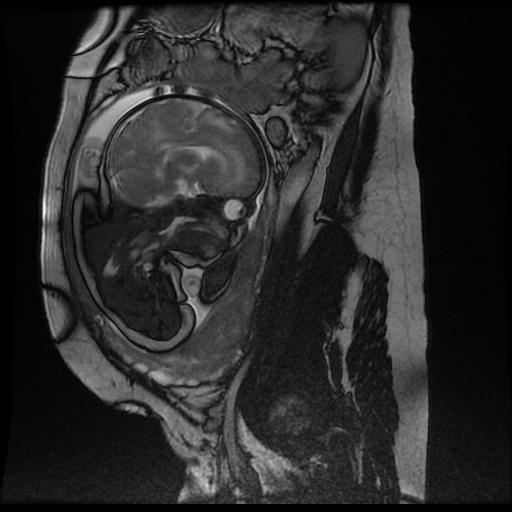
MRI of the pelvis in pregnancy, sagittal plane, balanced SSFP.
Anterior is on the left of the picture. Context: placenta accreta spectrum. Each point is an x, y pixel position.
Position of the fetal brain: (232, 169) and (139, 185).
Position of the fetal limb: (100, 227).
Position of the placenta: (251, 263).
Position of the subcutaneous fat: (403, 328).